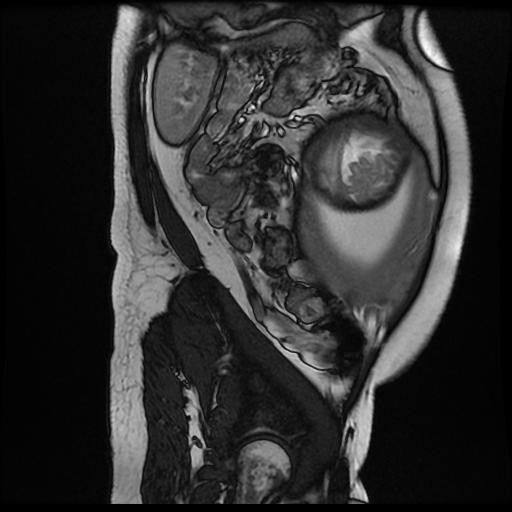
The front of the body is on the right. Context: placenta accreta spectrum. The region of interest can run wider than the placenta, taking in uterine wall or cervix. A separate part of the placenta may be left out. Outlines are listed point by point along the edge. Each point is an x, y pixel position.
Sagittal MRI of the gravid uterus, BTFE (balanced gradient echo).
Measurements: The placental region of interest fills about 3% of the picture. From top to bottom the region covers roughly 35% of the picture.
Position of the placental region of interest: outline 417,147 410,209 385,260 369,269 359,270 337,259 323,242 302,172 298,231 325,290 356,312 395,314 426,253 437,207 426,162.